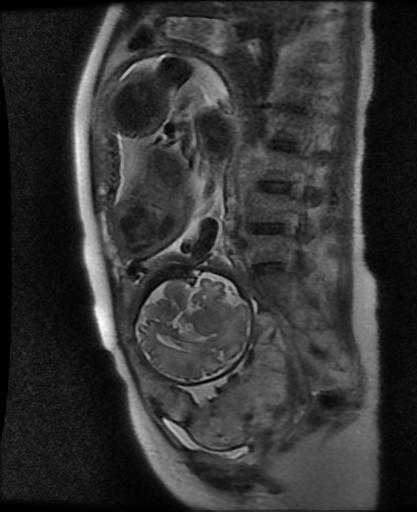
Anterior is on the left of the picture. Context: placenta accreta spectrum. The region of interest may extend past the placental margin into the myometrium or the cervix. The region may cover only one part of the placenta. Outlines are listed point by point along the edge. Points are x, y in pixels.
Sagittal MRI of a pregnant patient, single-shot TSE.
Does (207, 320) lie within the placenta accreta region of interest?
No, it is outside.
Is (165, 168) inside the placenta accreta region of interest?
No, it is outside.
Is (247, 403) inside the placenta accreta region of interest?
Yes, it lies within the region.
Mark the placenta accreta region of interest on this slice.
Placenta accreta region of interest: outline 119,278 137,285 128,297 129,338 142,369 201,405 247,359 259,313 263,305 272,309 288,326 304,382 307,400 297,421 253,446 223,452 194,444 140,388 121,332.